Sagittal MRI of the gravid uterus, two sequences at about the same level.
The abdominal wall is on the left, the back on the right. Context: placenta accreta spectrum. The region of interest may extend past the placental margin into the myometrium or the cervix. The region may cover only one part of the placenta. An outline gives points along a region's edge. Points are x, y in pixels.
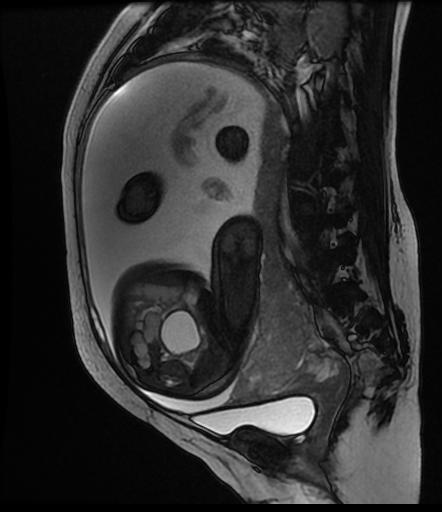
Image 1, balanced SSFP: placenta accreta region of interest, outline 269,90 284,114 288,137 278,191 278,233 285,261 296,270 319,333 346,360 349,383 337,404 307,395 228,404 261,328 264,229 254,210.
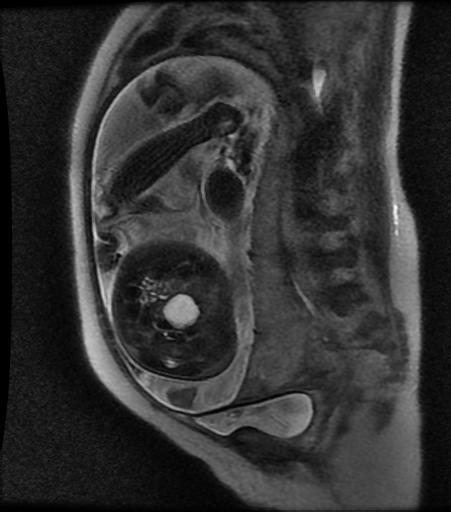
Image 2, single-shot turbo spin echo (ssh-TSE): region of interest, outline 279,107 286,131 278,180 281,240 294,289 330,342 342,376 336,390 293,389 235,402 253,353 253,218.